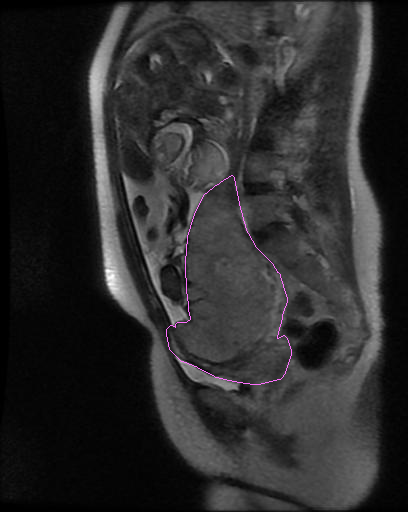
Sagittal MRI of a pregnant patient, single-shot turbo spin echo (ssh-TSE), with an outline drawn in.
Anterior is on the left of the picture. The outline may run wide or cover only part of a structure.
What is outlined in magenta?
The region of interest for placenta accreta. At its thickest the region measures about 45% of its long extent. It spans about 40% of the picture's height.